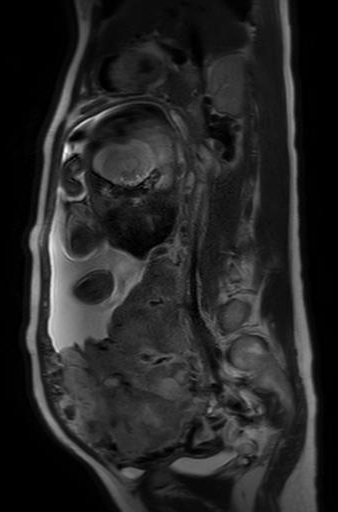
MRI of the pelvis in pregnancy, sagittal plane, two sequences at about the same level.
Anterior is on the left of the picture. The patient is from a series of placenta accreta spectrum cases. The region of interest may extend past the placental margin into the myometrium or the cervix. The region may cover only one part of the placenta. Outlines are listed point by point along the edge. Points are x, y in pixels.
Image 1, single-shot turbo spin echo: region of interest for placenta accreta, outline 176,245 190,256 192,320 205,361 228,397 228,422 211,451 149,468 118,468 67,424 48,395 43,347 63,356 72,348 80,351 88,337 98,345 160,250.
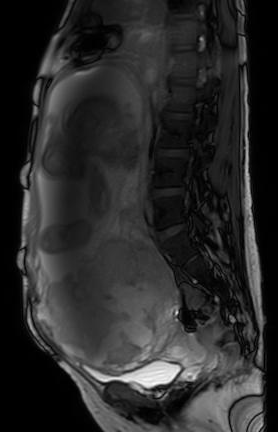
Image 2, balanced turbo field echo: region of interest, outline 137,204 171,269 179,295 174,320 186,335 194,335 201,351 198,361 154,359 110,374 52,346 34,305 49,284 61,283 69,274 78,285 82,266 98,256 103,240 118,232 120,210.